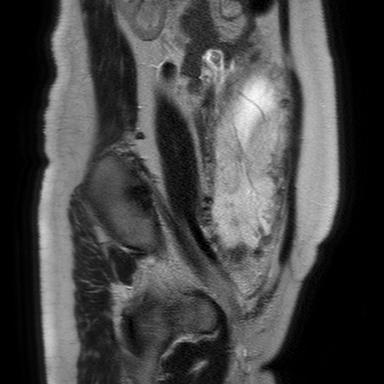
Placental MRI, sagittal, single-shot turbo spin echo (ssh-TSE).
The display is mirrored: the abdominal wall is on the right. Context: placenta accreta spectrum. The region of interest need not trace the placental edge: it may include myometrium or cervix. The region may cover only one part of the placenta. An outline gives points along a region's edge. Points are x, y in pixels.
The region of interest for placenta accreta fills about 7% of the picture. It is at most about 45% as thick as it is long.
Region of interest for placenta accreta: outline 225,87 208,112 203,190 216,243 225,255 241,257 262,248 277,223 289,111 266,117 241,150 226,124.